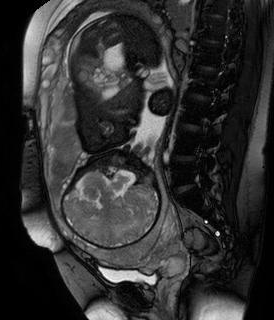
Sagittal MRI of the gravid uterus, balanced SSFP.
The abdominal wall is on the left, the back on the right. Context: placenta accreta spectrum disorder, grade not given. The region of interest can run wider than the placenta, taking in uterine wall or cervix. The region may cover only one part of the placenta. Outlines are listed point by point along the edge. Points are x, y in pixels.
{"placental region of interest": "outline 66,81 73,99 73,124 80,151 59,185 58,213 67,229 84,245 101,250 122,249 142,240 153,229 161,214 163,202 161,185 155,170 155,153 163,139 161,184 175,206 176,224 172,236 147,261 135,268 105,267 93,255 65,238 58,229 43,162 42,110 52,92"}
The region spans about 60% of the picture's height.